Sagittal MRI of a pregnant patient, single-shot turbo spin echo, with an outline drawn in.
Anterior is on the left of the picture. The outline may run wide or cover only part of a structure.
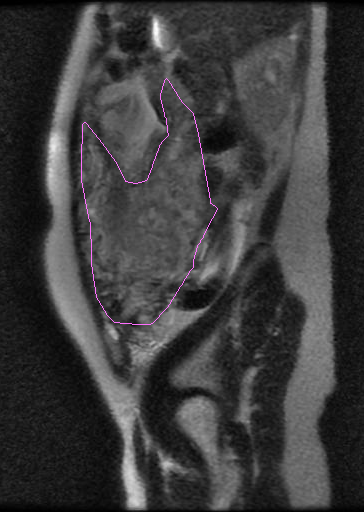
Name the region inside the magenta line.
The placental region of interest. It spans about 45% of the picture's height.